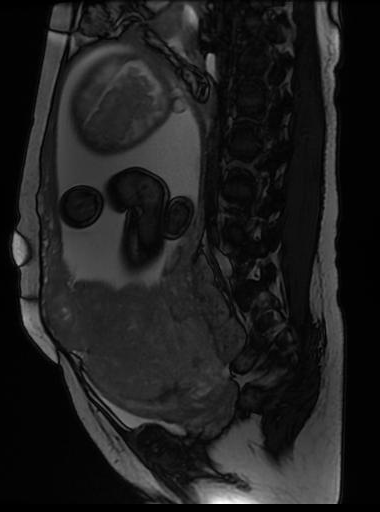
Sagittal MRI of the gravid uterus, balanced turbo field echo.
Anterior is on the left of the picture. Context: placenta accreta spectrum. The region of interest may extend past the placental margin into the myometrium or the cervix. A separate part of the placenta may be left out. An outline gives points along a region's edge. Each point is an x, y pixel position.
Placenta accreta region of interest: outline (202, 204) (201, 236) (186, 272) (188, 286) (208, 347) (233, 387) (204, 419) (124, 411) (88, 379) (73, 354) (44, 326) (40, 310) (44, 263) (58, 238) (69, 257) (74, 283) (78, 277) (110, 278) (115, 286) (139, 278) (150, 282) (193, 233).
The region spans about 40% of the picture's height. It fills about 11% of the picture.